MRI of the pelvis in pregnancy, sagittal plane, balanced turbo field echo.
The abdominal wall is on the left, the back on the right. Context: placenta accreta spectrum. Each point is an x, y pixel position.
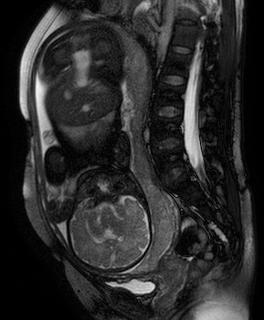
Placenta: (138, 74).
Maternal vertebral body: (165, 95).
Fetal trunk: (79, 97).
Fetal limb: (75, 159).
Fetal brain: (130, 213) and (124, 249).